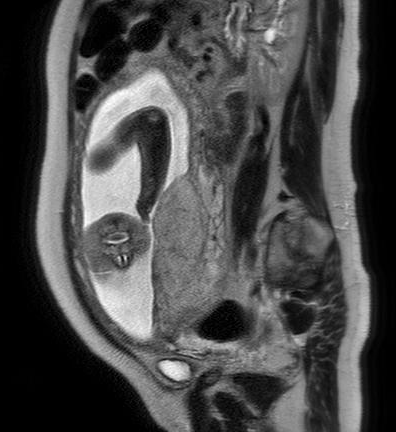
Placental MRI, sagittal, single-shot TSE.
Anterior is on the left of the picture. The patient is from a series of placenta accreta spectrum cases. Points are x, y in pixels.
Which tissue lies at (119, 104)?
Amniotic fluid.
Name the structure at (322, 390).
Gluteal muscle.
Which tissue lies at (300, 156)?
Paraspinal muscle.
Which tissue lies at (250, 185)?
Iliopsoas muscle.
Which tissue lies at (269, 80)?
Maternal kidney.